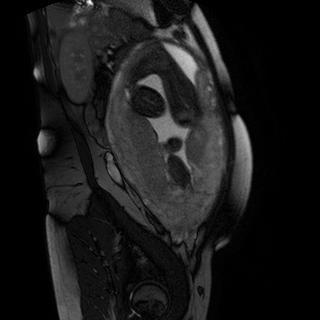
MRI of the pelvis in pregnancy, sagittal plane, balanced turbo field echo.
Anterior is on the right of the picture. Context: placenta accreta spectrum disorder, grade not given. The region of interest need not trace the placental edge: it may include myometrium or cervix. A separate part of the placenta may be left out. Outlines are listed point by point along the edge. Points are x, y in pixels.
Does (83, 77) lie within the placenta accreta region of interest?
No, it lies outside the region.
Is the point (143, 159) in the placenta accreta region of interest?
Yes, it is inside.
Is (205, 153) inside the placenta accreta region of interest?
Yes, it lies within the region.
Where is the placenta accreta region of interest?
Placenta accreta region of interest: outline (113, 99) (105, 127) (122, 177) (167, 231) (196, 227) (209, 211) (223, 175) (222, 127) (215, 117) (205, 117) (192, 128) (186, 148) (196, 177) (189, 190) (178, 191) (166, 182) (153, 129) (123, 101).